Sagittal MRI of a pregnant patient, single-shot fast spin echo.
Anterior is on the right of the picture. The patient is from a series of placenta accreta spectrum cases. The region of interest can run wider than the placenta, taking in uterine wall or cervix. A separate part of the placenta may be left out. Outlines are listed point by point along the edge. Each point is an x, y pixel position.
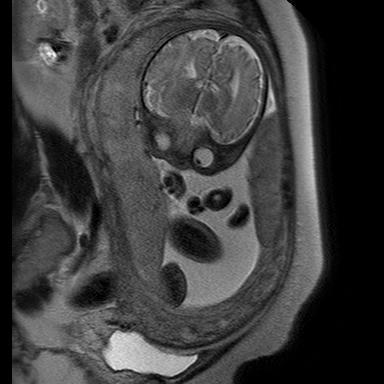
Position of the placental region of interest: outline (172, 10) (143, 19) (112, 46) (94, 69) (81, 99) (80, 130) (92, 157) (108, 227) (117, 303) (122, 320) (145, 334) (152, 325) (154, 280) (167, 221) (153, 165) (137, 133) (133, 77) (141, 54) (157, 36) (191, 21) (188, 13).
- The region fills about 11% of the picture.